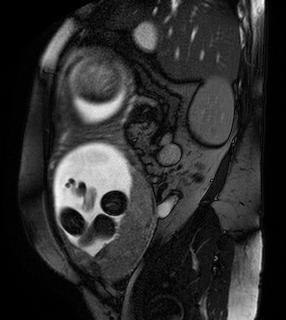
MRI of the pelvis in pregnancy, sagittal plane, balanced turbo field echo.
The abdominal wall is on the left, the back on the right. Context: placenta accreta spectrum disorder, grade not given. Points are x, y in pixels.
Fetal brain: (98, 76).
Maternal bowel: (178, 114).
Amniotic fluid: (64, 196).
Iliopsoas muscle: (180, 213).
Myometrium: (92, 266).
Subcutaneous fat: (240, 294).